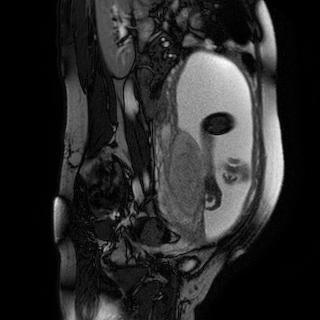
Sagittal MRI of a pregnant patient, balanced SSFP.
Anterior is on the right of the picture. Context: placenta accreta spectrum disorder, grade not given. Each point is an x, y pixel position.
Position of the maternal bowel: (230, 24).
Position of the paraspinal muscle: (95, 80) and (101, 111).
Position of the amniotic fluid: (226, 86) and (193, 105).
Position of the fetal limb: (217, 124).
Position of the placenta: (196, 197).
Position of the gluteal muscle: (80, 212) and (91, 279).